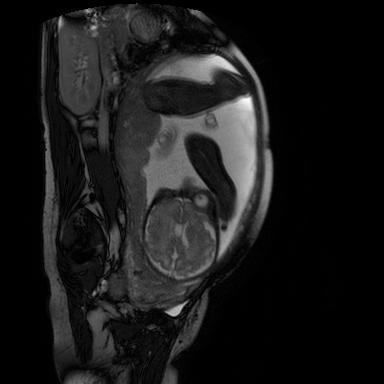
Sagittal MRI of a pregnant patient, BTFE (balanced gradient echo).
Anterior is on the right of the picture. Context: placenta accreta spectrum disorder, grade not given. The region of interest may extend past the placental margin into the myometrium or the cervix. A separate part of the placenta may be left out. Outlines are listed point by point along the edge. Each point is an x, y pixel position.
From top to bottom the placenta accreta region of interest covers roughly 60% of the picture.
Position of the placenta accreta region of interest: outline 135,79 127,86 117,119 116,169 128,213 121,266 127,298 149,309 173,307 187,299 203,276 179,286 147,268 142,251 145,177 140,166 151,156 147,147 160,116 147,108.